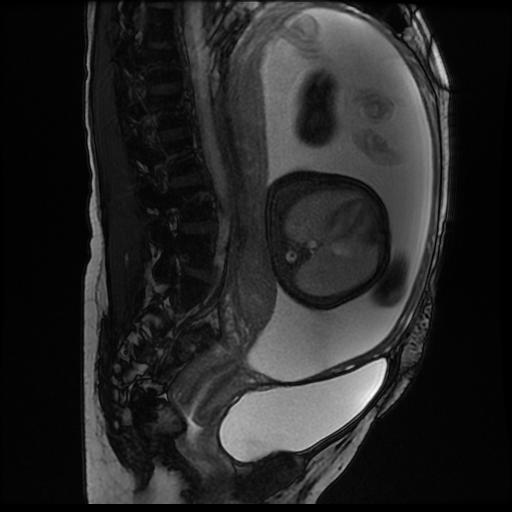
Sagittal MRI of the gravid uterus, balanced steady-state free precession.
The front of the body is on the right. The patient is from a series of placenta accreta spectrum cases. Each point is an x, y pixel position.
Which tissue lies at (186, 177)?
Maternal vertebral body.
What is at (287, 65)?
Amniotic fluid.
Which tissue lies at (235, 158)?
Placenta.
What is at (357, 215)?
Fetal brain.
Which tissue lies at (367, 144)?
Umbilical cord.